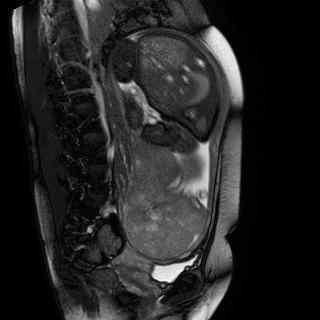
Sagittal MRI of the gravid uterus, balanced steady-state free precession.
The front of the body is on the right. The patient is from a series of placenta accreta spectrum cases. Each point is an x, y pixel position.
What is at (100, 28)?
Maternal bowel.
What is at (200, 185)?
Amniotic fluid.
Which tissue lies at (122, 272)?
Cervix.
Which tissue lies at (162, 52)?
Fetal trunk.
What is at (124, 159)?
Myometrium.